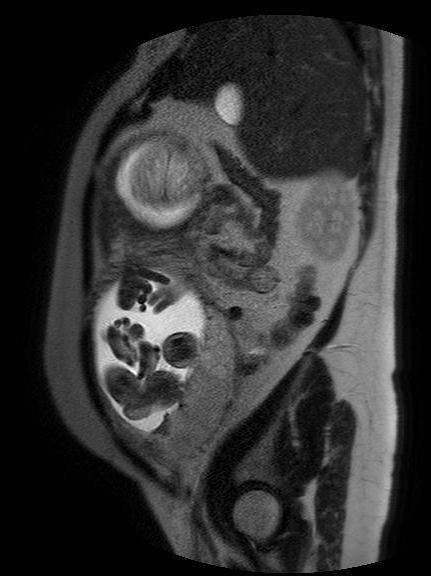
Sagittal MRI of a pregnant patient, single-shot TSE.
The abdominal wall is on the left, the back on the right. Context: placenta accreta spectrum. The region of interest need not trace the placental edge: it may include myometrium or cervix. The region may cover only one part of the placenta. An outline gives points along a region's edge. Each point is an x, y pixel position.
The placental region of interest takes up about 3% of the picture's area.
Placental region of interest: outline (209, 304) (225, 316) (234, 337) (236, 377) (230, 403) (213, 438) (189, 464) (171, 466) (131, 439) (117, 417) (132, 428) (149, 431) (177, 407) (206, 347).